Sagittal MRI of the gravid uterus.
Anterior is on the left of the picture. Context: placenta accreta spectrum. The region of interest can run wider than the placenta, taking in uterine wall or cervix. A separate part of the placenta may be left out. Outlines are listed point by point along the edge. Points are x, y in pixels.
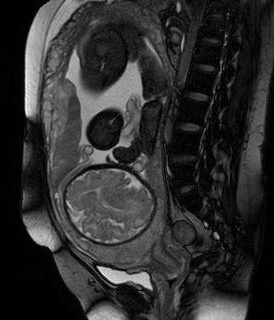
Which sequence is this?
BTFE (balanced gradient echo).
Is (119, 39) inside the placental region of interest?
No, it is outside.
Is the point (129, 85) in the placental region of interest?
No, it is outside.
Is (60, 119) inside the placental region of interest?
Yes, it lies within the region.
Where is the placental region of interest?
Placental region of interest: outline 70,90 76,94 79,110 78,159 63,174 57,185 54,197 57,210 73,232 93,246 127,246 143,237 158,214 158,199 145,170 152,159 162,129 171,234 191,257 175,276 166,277 141,266 123,267 92,259 74,247 57,222 48,186 43,112 52,100.